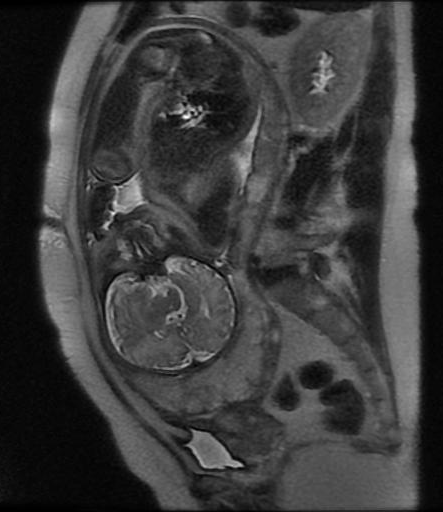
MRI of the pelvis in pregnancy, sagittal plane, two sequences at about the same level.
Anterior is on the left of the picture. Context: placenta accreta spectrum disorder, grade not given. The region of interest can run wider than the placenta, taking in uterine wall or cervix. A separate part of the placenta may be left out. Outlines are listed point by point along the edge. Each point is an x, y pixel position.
Image 1, single-shot TSE: placental region of interest, outline 246,49 261,59 282,97 288,126 281,173 253,234 248,264 278,334 261,395 249,402 278,425 279,442 267,456 249,453 216,428 176,420 134,388 124,371 170,380 189,378 216,367 235,341 241,309 230,254 247,184 255,172 264,109 259,90 251,82.
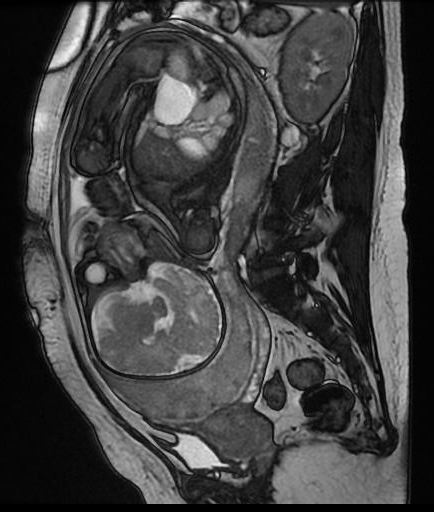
Image 2, balanced turbo field echo: region of interest, outline 256,75 267,92 278,135 275,161 236,264 243,285 268,324 267,366 253,408 270,421 272,440 258,455 240,460 195,434 160,426 144,417 120,400 93,362 104,372 130,381 164,381 211,368 221,356 233,326 231,301 220,288 219,266 230,225 241,139 251,113 248,90.